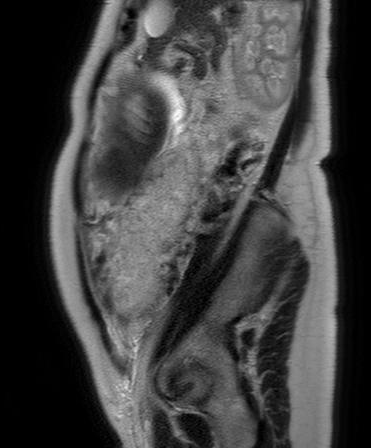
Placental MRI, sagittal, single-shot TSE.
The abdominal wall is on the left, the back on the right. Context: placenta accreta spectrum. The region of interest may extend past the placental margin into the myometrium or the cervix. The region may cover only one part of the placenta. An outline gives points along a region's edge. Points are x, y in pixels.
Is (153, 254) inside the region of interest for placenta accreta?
Yes.
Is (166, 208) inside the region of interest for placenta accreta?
Yes, it is inside.
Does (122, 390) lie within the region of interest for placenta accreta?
No, it lies outside the region.
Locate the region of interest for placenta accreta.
Region of interest for placenta accreta: outline (214, 117) (214, 169) (176, 279) (156, 309) (120, 316) (97, 288) (89, 260) (156, 164).